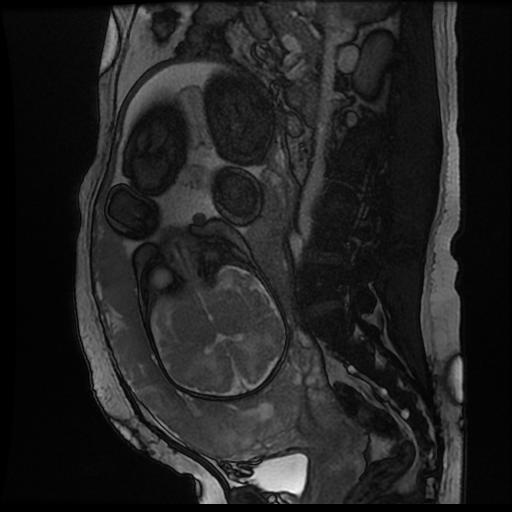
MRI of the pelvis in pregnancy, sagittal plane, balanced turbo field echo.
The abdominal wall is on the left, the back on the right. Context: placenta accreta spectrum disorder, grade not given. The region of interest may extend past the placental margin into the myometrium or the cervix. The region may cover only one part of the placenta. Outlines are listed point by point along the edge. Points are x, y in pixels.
Placenta accreta region of interest: outline 269,167 292,192 293,324 312,338 334,397 364,435 350,458 308,451 228,460 202,455 175,438 125,385 101,324 94,289 95,210 127,254 145,335 164,376 207,401 248,405 263,398 288,371 291,351 289,320 249,231 267,197.
The region spans about 55% of the picture's height.